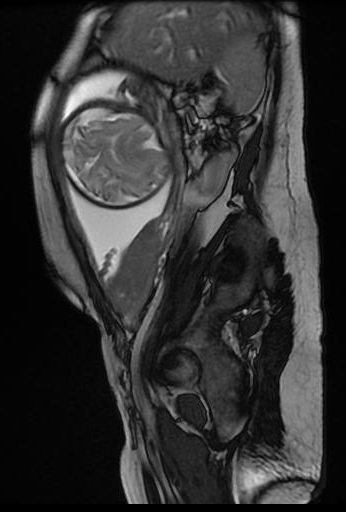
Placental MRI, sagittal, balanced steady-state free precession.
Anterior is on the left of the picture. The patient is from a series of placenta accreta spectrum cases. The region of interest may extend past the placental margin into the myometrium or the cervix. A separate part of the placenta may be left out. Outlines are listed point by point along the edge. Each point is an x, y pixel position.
The placenta accreta region of interest fills about 2% of the picture. From top to bottom the region covers roughly 25% of the picture.
{"placenta accreta region of interest": "outline (174, 209) (176, 231) (135, 330) (116, 313) (105, 290) (117, 276) (137, 234)"}